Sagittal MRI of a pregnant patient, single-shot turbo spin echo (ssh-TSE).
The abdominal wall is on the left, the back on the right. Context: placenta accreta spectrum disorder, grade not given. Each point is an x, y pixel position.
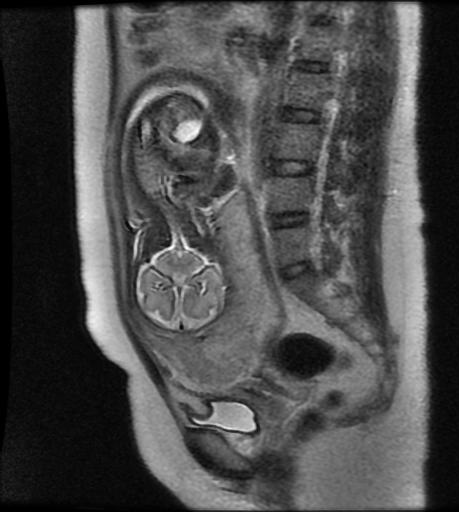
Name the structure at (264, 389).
Cervix.
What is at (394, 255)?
Subcutaneous fat.
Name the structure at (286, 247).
Maternal vertebral body.
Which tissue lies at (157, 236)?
Amniotic fluid.
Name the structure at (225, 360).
Placenta.